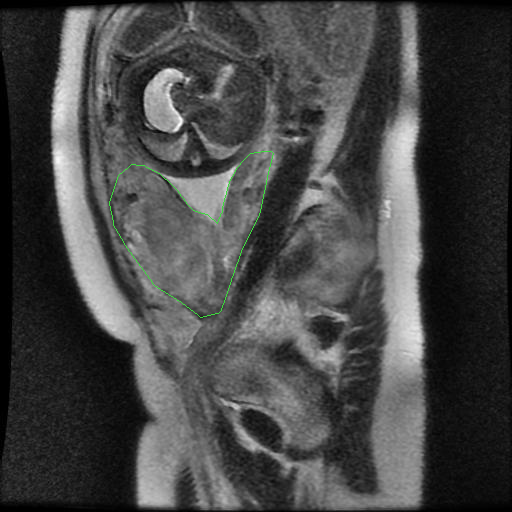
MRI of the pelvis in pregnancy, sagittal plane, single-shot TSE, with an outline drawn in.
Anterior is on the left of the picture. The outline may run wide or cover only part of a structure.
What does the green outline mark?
The placental region of interest. It takes up about 5% of the picture's area. From top to bottom the region covers roughly 30% of the picture.